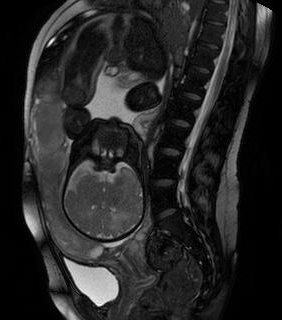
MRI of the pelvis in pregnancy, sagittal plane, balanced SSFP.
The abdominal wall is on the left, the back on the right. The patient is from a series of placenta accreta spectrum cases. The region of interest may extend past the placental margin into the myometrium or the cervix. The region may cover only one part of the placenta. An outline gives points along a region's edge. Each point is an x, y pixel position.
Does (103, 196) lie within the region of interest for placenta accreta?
No, it lies outside the region.
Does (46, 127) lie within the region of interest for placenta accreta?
Yes, it is inside.
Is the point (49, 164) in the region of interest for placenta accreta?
Yes, it is inside.
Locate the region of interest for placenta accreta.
Region of interest for placenta accreta: outline 52,75 58,76 64,139 63,171 56,184 58,209 76,234 102,247 118,249 132,241 139,246 145,266 153,273 146,285 133,288 108,264 74,261 57,246 44,214 31,156 29,122 35,92.